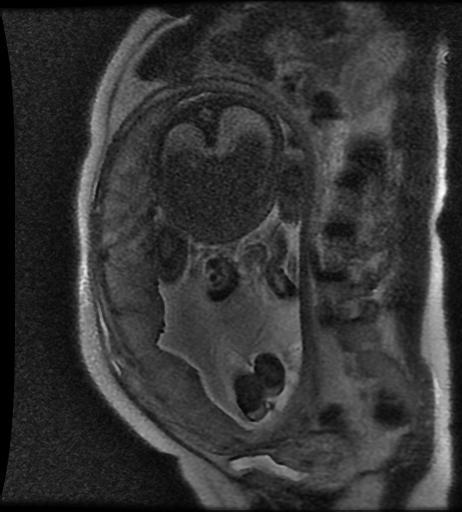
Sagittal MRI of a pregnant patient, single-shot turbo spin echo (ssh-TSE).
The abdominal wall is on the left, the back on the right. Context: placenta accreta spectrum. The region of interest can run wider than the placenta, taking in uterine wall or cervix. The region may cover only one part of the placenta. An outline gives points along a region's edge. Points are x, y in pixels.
Position of the placenta accreta region of interest: outline 144,155 154,160 151,280 164,312 152,341 196,367 205,390 246,429 283,443 255,452 214,452 169,429 126,386 107,326 94,232 112,164 107,160.
- The region takes up about 7% of the picture's area.